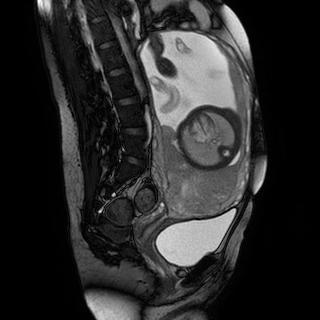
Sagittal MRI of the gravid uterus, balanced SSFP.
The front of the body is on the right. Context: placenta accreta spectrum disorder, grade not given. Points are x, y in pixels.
Position of the amniotic fluid: (208, 83).
Position of the fetal brain: (187, 142).
Position of the cervix: (148, 228).
Position of the maternal bladder: (181, 245).